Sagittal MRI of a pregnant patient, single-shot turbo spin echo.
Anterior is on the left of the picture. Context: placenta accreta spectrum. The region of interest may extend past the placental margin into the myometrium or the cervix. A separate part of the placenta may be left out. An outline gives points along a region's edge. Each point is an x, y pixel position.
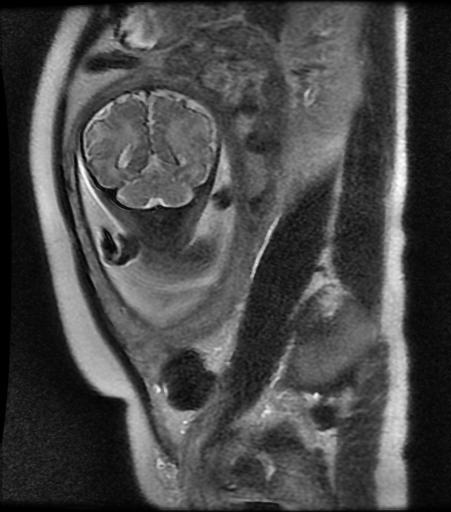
Placenta accreta region of interest: outline 69,161 75,162 81,216 98,263 129,311 141,323 160,329 187,320 210,303 220,285 245,208 248,275 243,296 209,332 173,344 154,380 124,348 106,320 68,204 65,176.
- The region spans about 45% of the picture's height.